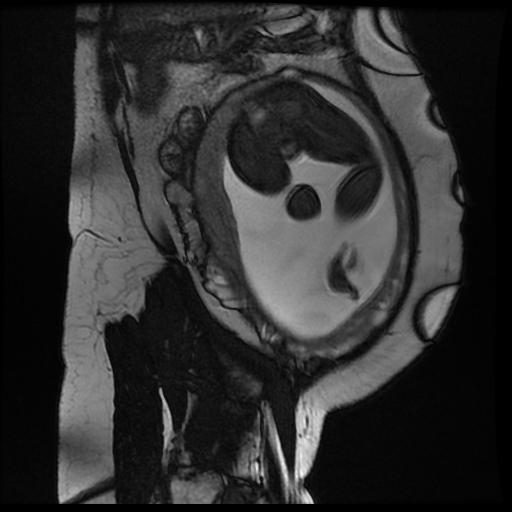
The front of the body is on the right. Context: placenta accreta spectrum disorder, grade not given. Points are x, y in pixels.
MRI of the pelvis in pregnancy, sagittal plane, balanced SSFP.
Maternal bowel: (220, 39).
Subcutaneous fat: (398, 107).
Placenta: (214, 143).
Amniotic fluid: (312, 244) and (284, 289).
Gluteal muscle: (137, 443).